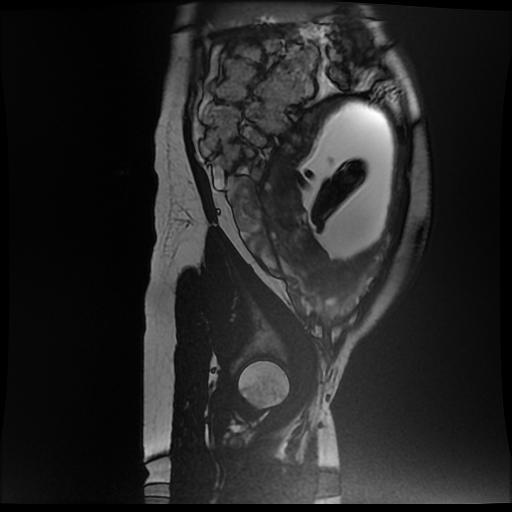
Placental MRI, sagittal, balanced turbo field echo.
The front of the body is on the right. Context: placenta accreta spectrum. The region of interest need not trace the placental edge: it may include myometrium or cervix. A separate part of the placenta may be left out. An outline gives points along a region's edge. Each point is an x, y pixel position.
Position of the placental region of interest: outline 335,97 320,103 280,139 263,187 264,214 289,294 299,313 319,325 333,324 352,312 387,253 389,235 389,227 366,252 330,260 307,223 293,179 294,167 337,106.
The region spans about 45% of the picture's height. It takes up about 4% of the picture's area.